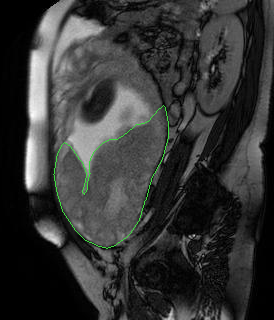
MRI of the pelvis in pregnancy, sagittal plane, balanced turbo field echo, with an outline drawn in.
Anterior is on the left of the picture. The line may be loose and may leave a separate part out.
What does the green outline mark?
The placental region of interest. It spans about 45% of the picture's height.